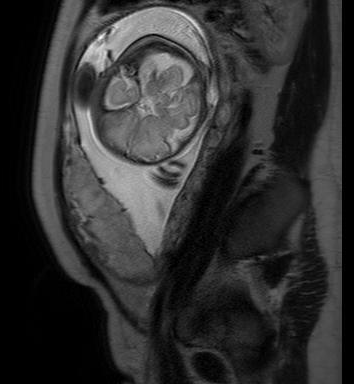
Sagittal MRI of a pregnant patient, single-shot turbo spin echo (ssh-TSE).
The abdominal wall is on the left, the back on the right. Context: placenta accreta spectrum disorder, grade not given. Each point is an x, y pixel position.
Position of the fetal brain: (172, 98).
Position of the placenta: (90, 204) and (125, 263).
Position of the iliopsoas muscle: (219, 212).
Position of the gluteal muscle: (299, 306).
Position of the hip or thigh muscle: (169, 359).
Position of the femoral head: (205, 362).